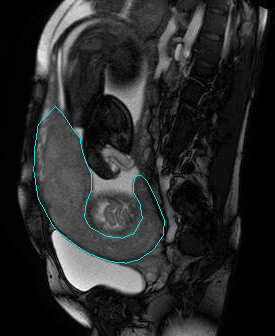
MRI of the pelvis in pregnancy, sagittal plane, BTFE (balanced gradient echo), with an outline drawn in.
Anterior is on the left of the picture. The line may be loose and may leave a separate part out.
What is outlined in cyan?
The placental region of interest. It fills about 8% of the picture. It spans about 45% of the picture's height.